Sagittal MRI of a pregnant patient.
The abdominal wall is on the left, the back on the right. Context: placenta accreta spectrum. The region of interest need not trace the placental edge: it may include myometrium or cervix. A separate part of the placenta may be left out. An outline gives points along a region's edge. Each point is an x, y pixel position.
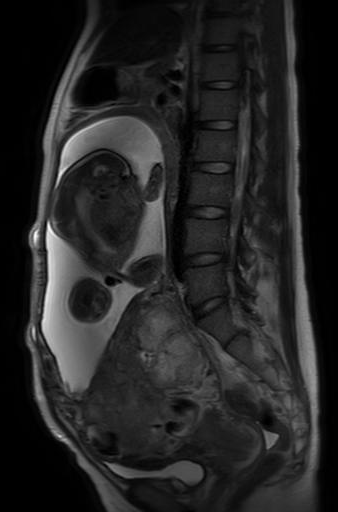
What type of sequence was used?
Single-shot fast spin echo.
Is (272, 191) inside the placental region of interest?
No, it is outside.
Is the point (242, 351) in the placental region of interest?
No.
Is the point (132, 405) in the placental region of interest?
Yes, it lies within the region.
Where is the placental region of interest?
Placental region of interest: outline (170, 281) (208, 357) (223, 406) (258, 434) (259, 450) (243, 470) (224, 473) (192, 461) (143, 468) (104, 458) (79, 437) (49, 392) (47, 379) (82, 399) (129, 303).